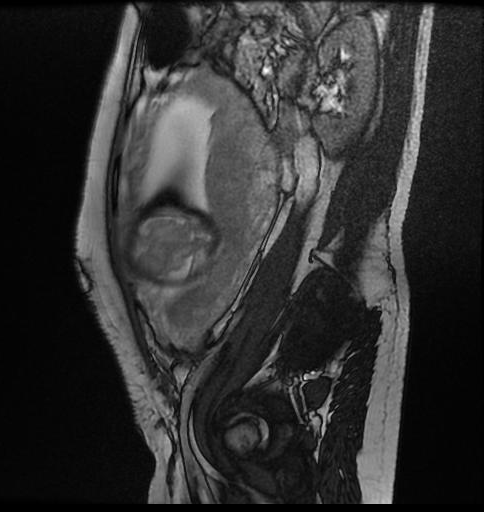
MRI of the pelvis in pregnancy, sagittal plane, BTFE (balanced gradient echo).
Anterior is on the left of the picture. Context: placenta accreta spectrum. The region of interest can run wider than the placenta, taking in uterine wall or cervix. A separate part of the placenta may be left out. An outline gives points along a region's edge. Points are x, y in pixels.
{"placenta accreta region of interest": "outline (219, 116) (265, 126) (274, 148) (278, 203) (241, 287) (219, 321) (192, 353) (178, 351) (161, 345) (152, 324) (155, 309) (172, 294) (194, 287) (212, 273) (223, 252) (221, 226) (206, 180)"}
The region spans about 45% of the picture's height.